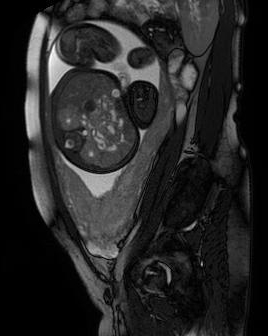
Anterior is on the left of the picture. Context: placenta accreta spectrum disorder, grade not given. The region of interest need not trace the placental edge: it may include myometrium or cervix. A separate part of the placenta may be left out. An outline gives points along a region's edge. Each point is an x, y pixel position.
MRI of the pelvis in pregnancy, sagittal plane, BTFE (balanced gradient echo).
Position of the placental region of interest: outline (161, 68) (173, 98) (173, 122) (152, 160) (139, 195) (136, 219) (129, 234) (117, 244) (116, 256) (109, 259) (90, 253) (55, 176) (50, 146) (96, 197) (112, 192) (140, 150) (157, 110).
The region takes up about 7% of the picture's area.